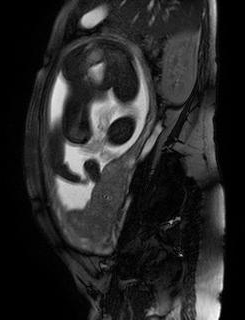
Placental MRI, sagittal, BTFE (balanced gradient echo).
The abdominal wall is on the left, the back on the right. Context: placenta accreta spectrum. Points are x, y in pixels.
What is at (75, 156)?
Amniotic fluid.
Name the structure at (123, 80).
Fetal limb.
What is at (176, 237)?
Hip bone.
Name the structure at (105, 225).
Placenta.
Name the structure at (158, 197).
Iliopsoas muscle.